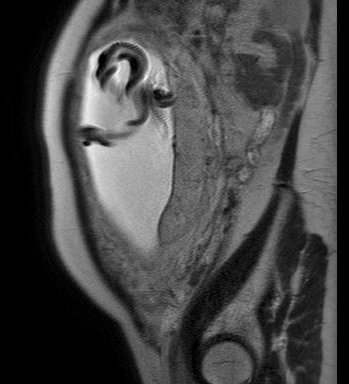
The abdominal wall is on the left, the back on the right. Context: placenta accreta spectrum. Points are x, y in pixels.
Placental MRI, sagittal, single-shot TSE.
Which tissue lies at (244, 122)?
Maternal bowel.
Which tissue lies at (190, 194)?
Placenta.
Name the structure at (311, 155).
Subcutaneous fat.
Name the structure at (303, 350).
Gluteal muscle.
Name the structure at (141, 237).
Amniotic fluid.